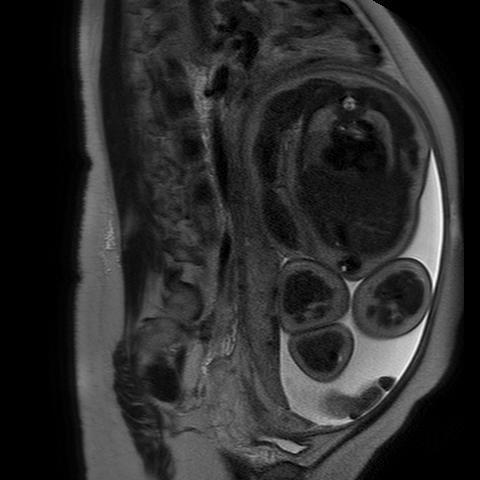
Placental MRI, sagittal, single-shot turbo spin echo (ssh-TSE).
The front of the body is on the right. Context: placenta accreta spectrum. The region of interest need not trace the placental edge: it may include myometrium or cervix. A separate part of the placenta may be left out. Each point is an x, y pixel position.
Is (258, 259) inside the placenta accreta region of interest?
Yes.
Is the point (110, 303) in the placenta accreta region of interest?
No.
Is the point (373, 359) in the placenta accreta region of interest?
No, it lies outside the region.